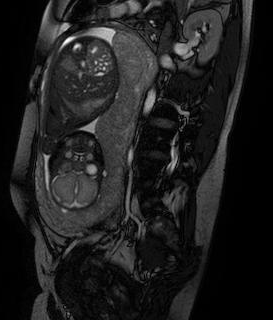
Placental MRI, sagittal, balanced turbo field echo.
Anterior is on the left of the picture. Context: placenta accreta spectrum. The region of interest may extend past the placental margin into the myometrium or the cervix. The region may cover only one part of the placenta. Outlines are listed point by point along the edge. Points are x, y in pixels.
Placenta accreta region of interest: outline (117, 22) (141, 35) (155, 54) (158, 66) (152, 85) (145, 90) (135, 133) (126, 153) (123, 195) (119, 205) (84, 235) (69, 236) (57, 232) (59, 218) (62, 214) (90, 208) (100, 197) (103, 176) (107, 177) (108, 166) (96, 133) (96, 122) (110, 109) (122, 82) (112, 45) (119, 27).
From top to bottom the region covers roughly 65% of the picture. It fills about 8% of the picture.